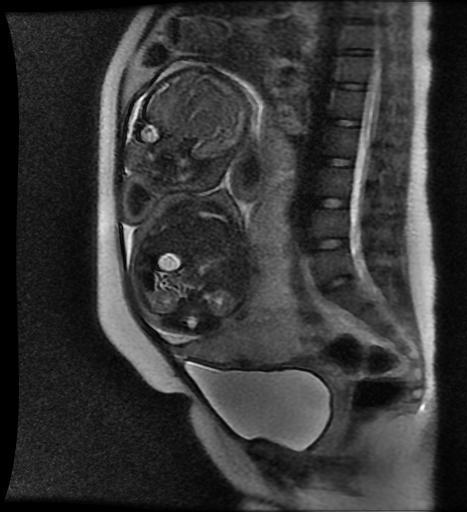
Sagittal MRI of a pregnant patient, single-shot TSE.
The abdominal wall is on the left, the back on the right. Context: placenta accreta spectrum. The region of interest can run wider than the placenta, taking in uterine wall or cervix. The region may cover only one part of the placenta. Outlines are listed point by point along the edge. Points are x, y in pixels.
- At its thickest the placenta accreta region of interest measures about 25% of its long extent.
Position of the placenta accreta region of interest: outline (267, 102) (283, 117) (297, 145) (295, 188) (286, 240) (291, 283) (310, 342) (297, 362) (259, 368) (212, 367) (176, 349) (224, 333) (248, 311) (262, 288) (266, 271) (253, 230) (253, 218) (263, 194) (263, 124).